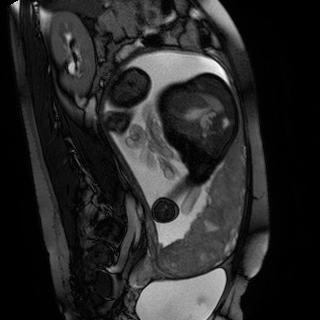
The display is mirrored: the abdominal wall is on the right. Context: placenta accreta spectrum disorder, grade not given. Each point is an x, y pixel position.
Sagittal MRI of a pregnant patient, BTFE (balanced gradient echo).
Position of the maternal bowel: (179, 31).
Position of the amniotic fluid: (203, 64) and (152, 179).
Position of the fetal trunk: (195, 99) and (201, 160).
Position of the placenta: (218, 213).
Position of the maternal bladder: (156, 292) and (194, 295).